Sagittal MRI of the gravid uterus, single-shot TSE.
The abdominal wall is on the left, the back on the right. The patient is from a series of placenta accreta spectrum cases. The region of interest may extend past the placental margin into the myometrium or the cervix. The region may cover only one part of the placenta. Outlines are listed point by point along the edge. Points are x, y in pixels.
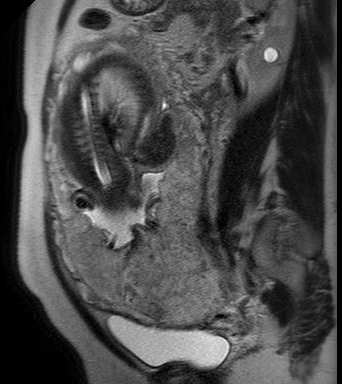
Position of the region of interest for placenta accreta: outline (194, 116) (207, 145) (195, 232) (225, 279) (220, 305) (207, 321) (190, 328) (150, 324) (86, 303) (68, 283) (53, 247) (49, 145) (60, 188) (76, 214) (103, 234) (109, 247) (122, 250) (161, 222) (160, 182) (179, 154).
From top to bottom the region covers roughly 55% of the picture. It takes up about 13% of the picture's area.